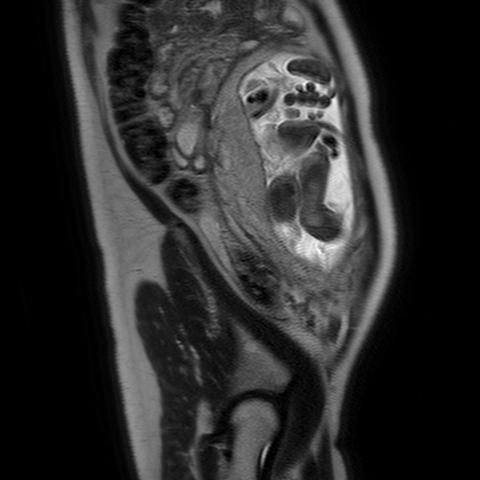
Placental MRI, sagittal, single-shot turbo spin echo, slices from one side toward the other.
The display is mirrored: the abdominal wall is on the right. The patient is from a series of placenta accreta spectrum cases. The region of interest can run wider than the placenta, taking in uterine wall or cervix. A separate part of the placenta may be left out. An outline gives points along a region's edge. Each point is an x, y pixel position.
Image 1: placental region of interest, outline (267, 45) (232, 63) (214, 102) (207, 149) (231, 226) (294, 285) (303, 271) (266, 223) (261, 158) (236, 95) (242, 74) (270, 56) (273, 47).
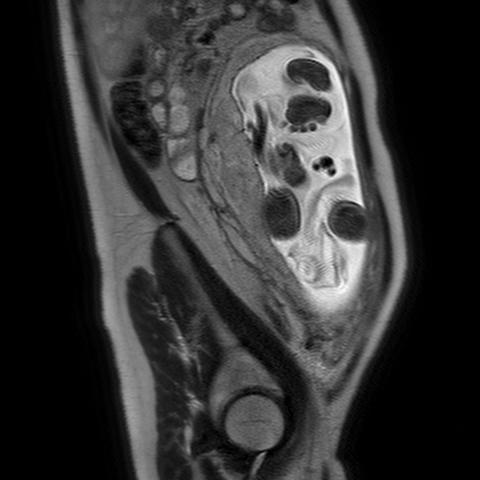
Image 2: region of interest, outline (294, 37) (265, 37) (234, 44) (213, 77) (201, 113) (198, 166) (227, 234) (304, 310) (296, 282) (262, 228) (259, 181) (231, 90) (231, 83) (244, 65).
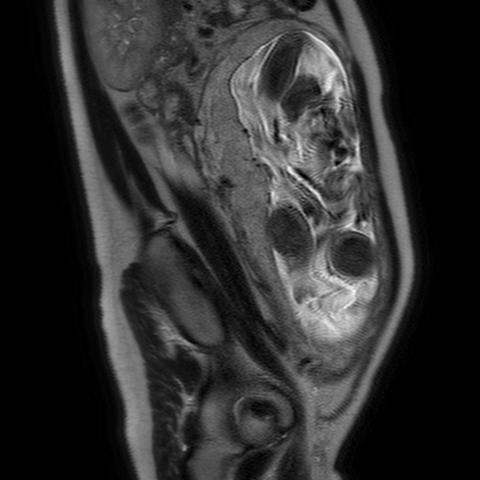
Image 3: region of interest, outline (289, 16) (257, 24) (215, 59) (193, 140) (208, 190) (238, 230) (254, 281) (282, 325) (297, 338) (300, 333) (271, 250) (266, 175) (252, 156) (225, 85) (237, 65) (287, 29) (307, 29) (329, 41) (309, 22).
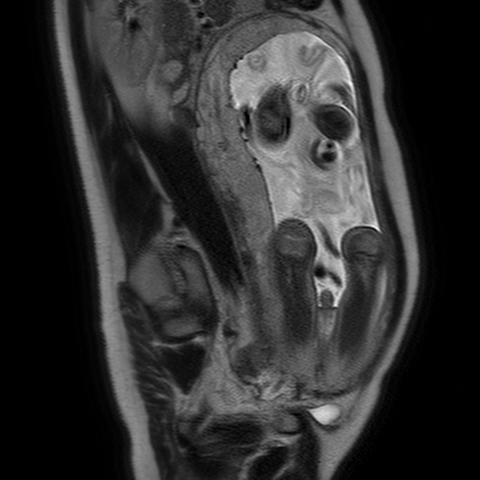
Image 4: region of interest, outline (282, 10) (258, 13) (230, 25) (205, 57) (197, 87) (201, 158) (243, 254) (258, 335) (279, 357) (279, 300) (268, 264) (268, 200) (228, 99) (226, 77) (235, 59) (254, 42) (287, 28) (315, 28) (309, 21).
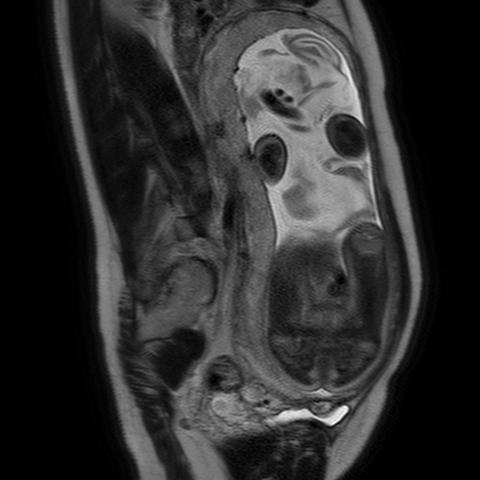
Image 5: region of interest, outline (287, 7) (243, 12) (213, 35) (199, 73) (202, 103) (219, 168) (235, 195) (238, 264) (233, 337) (238, 360) (254, 381) (272, 393) (289, 400) (308, 400) (280, 382) (260, 353) (257, 314) (273, 236) (265, 196) (244, 137) (231, 71) (241, 49) (252, 41) (282, 26) (304, 25) (339, 45) (355, 76) (346, 39) (340, 32) (315, 14).
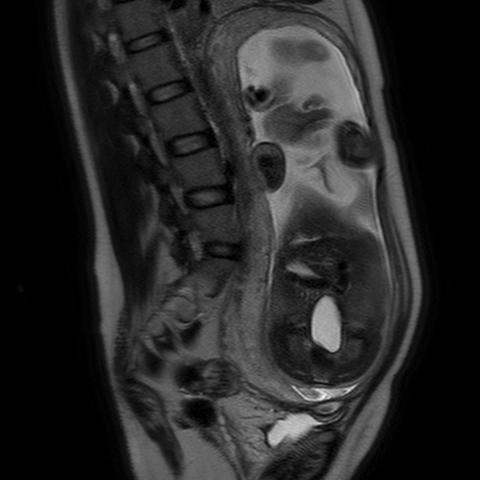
Image 6: region of interest, outline (272, 5) (240, 5) (210, 31) (205, 67) (236, 144) (239, 199) (245, 232) (240, 267) (224, 304) (220, 338) (228, 359) (251, 387) (271, 399) (308, 403) (293, 392) (261, 353) (258, 331) (272, 233) (266, 206) (248, 171) (249, 134) (234, 79) (234, 47) (248, 32) (259, 27) (297, 22) (345, 47) (344, 35) (320, 14).
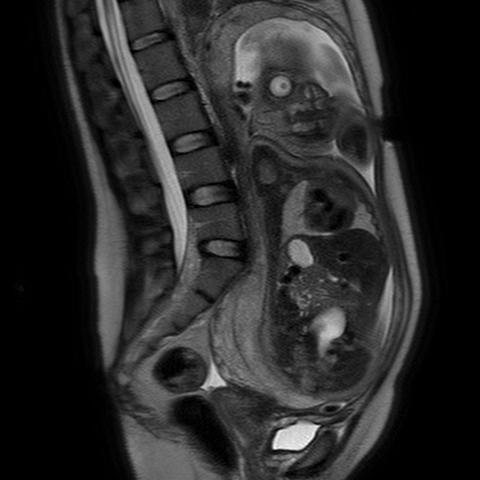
Image 7: region of interest, outline (260, 1) (222, 14) (203, 57) (250, 238) (247, 264) (222, 296) (210, 327) (223, 375) (244, 390) (215, 395) (228, 418) (250, 432) (282, 417) (334, 411) (345, 402) (299, 394) (264, 361) (259, 340) (264, 234) (245, 169) (245, 125) (231, 98) (229, 70) (234, 42) (256, 20) (311, 22) (352, 62) (350, 45) (318, 9).
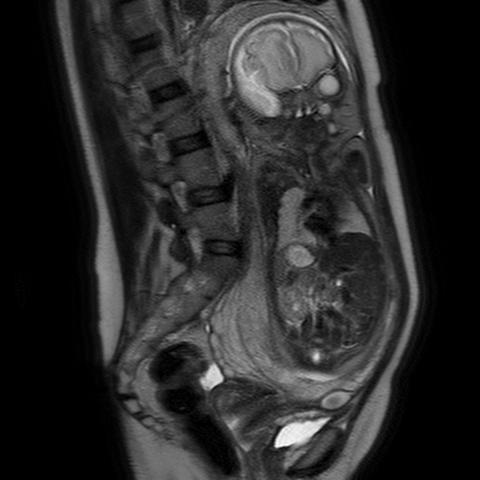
Image 8: region of interest, outline (243, 0) (216, 13) (198, 48) (198, 74) (200, 105) (234, 170) (242, 239) (240, 269) (213, 309) (210, 339) (223, 373) (249, 381) (216, 388) (212, 395) (236, 442) (250, 446) (281, 416) (336, 408) (351, 397) (348, 378) (306, 383) (287, 372) (273, 350) (246, 150) (220, 88) (227, 40) (254, 16) (295, 11) (332, 24) (301, 3).
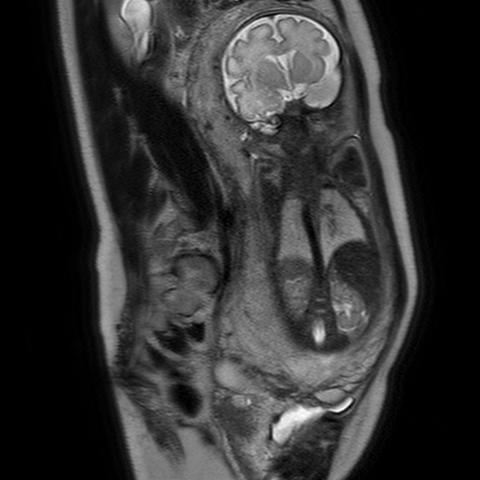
Image 9: region of interest, outline (261, 1) (223, 10) (195, 44) (187, 87) (192, 115) (233, 207) (235, 255) (216, 325) (218, 354) (276, 391) (313, 379) (325, 366) (287, 344) (273, 313) (251, 209) (248, 155) (223, 118) (210, 83) (216, 47) (232, 23) (255, 9) (302, 6).
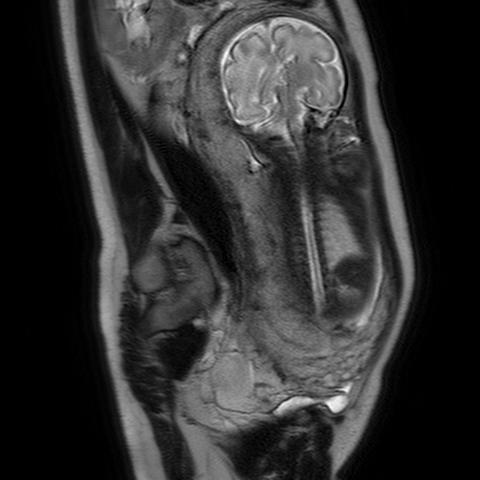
Image 10: region of interest, outline (260, 3) (226, 13) (199, 43) (185, 113) (190, 140) (229, 222) (238, 261) (236, 304) (256, 363) (286, 390) (324, 391) (365, 365) (350, 342) (300, 315) (285, 298) (264, 227) (262, 188) (224, 119) (210, 77) (223, 37) (251, 16) (287, 5).
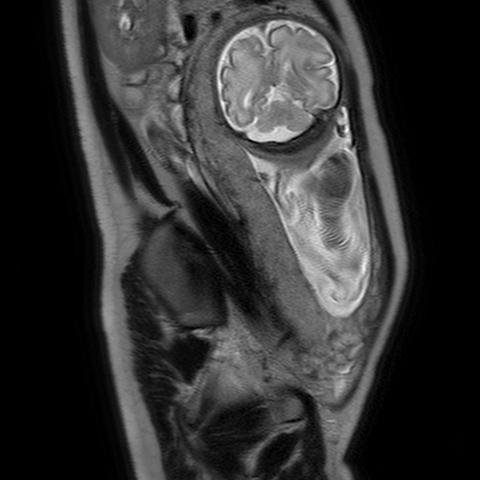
Image 11: region of interest, outline (255, 10) (229, 16) (199, 39) (184, 80) (187, 124) (212, 192) (235, 216) (267, 296) (294, 348) (313, 376) (341, 374) (366, 343) (361, 330) (330, 315) (316, 302) (270, 200) (245, 156) (210, 112) (210, 58) (223, 34).
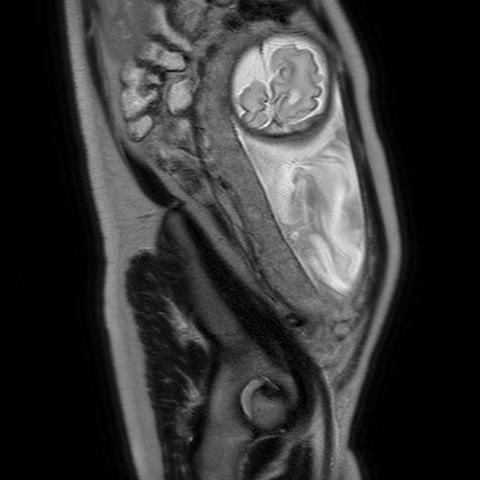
Image 12: region of interest, outline (264, 22) (235, 32) (214, 50) (199, 89) (198, 153) (220, 213) (273, 304) (331, 336) (349, 329) (362, 309) (325, 301) (306, 279) (277, 230) (222, 102) (229, 60).